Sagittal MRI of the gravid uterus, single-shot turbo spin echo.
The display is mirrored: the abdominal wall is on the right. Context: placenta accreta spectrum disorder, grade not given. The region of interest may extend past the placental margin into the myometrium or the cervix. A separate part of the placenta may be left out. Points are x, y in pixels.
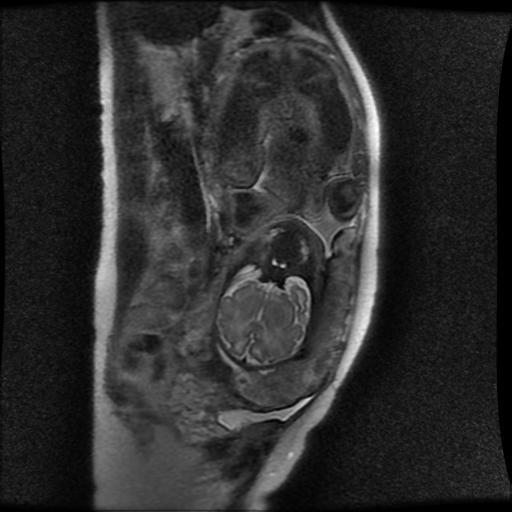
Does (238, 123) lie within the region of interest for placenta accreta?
No, it lies outside the region.
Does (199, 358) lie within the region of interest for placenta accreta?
Yes.